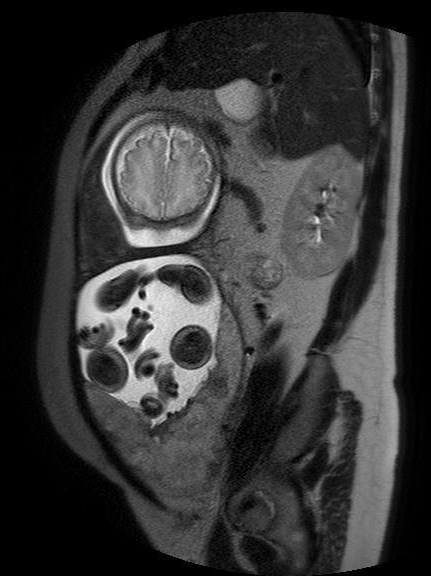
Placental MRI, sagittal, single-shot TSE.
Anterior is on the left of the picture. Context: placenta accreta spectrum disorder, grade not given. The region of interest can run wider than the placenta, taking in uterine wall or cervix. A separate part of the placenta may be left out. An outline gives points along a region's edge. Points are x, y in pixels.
The placental region of interest takes up about 4% of the picture's area.
Placental region of interest: outline 228,305 240,337 235,396 210,479 194,498 177,498 151,485 109,445 82,381 120,401 151,430 165,433 202,396 216,372.